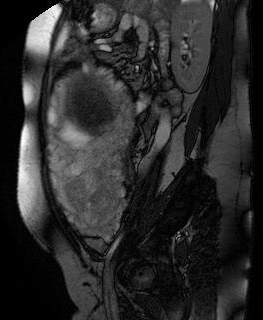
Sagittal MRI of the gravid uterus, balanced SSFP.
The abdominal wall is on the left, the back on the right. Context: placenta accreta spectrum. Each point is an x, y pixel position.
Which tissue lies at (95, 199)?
Placenta.
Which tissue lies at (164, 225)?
Hip bone.
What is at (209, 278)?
Gluteal muscle.
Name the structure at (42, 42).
Subcutaneous fat.
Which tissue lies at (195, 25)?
Maternal kidney.